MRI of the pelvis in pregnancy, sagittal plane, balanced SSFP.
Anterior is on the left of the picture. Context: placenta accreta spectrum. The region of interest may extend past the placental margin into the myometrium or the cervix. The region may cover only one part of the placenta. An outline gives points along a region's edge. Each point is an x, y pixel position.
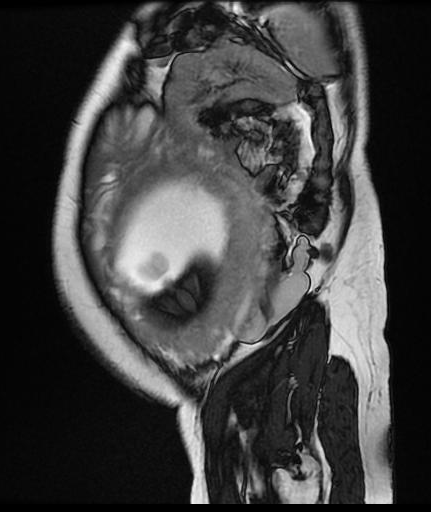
Position of the placenta accreta region of interest: outline (195, 157) (231, 171) (263, 196) (275, 220) (276, 250) (252, 312) (224, 355) (170, 365) (138, 342) (116, 301) (172, 330) (191, 328) (211, 307) (232, 233) (225, 201) (170, 168) (175, 158).
- The region spans about 40% of the picture's height.